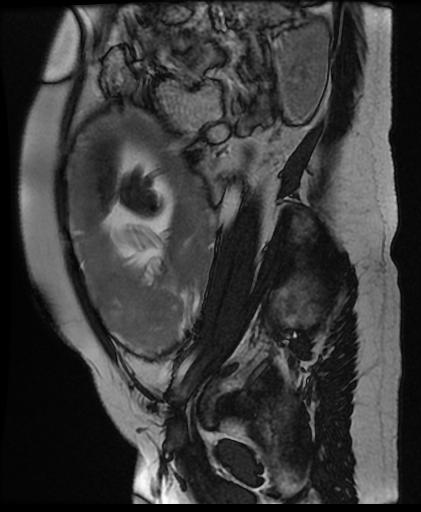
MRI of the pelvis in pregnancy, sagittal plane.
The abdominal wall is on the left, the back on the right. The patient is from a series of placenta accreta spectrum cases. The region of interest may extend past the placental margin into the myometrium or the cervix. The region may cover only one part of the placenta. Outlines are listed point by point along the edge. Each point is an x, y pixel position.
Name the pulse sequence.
BTFE (balanced gradient echo).
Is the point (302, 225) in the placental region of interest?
No, it lies outside the region.
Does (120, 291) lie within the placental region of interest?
Yes, it lies within the region.
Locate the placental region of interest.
Placental region of interest: outline (129, 108) (175, 142) (210, 195) (215, 216) (197, 315) (179, 345) (143, 358) (114, 337) (88, 288) (69, 215) (75, 136) (98, 113) (113, 110) (117, 125) (99, 140) (94, 161) (103, 233) (129, 266) (162, 274) (173, 227) (169, 184) (164, 167) (133, 129).